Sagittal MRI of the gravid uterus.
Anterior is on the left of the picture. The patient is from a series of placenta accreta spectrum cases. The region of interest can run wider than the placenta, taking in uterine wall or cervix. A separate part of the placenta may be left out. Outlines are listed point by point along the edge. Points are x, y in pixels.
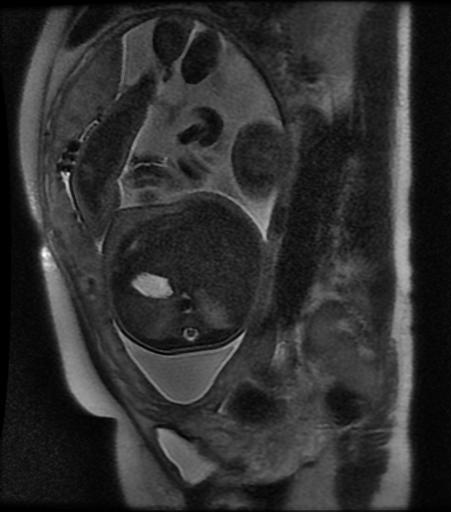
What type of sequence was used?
Single-shot turbo spin echo.
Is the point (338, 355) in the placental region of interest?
No, it is outside.
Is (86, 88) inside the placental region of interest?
Yes, it is inside.
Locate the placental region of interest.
Placental region of interest: outline 115,25 121,42 118,87 55,164 63,196 99,256 104,313 119,341 167,402 182,405 211,392 214,412 227,425 215,438 194,437 138,409 108,366 55,236 44,184 44,137 55,95 76,61.